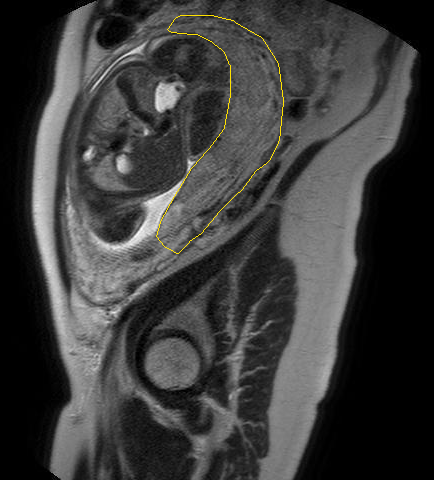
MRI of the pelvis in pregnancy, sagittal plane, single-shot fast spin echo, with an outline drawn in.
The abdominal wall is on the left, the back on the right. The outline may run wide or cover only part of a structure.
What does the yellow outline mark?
The region of interest for placenta accreta. It spans about 50% of the picture's height.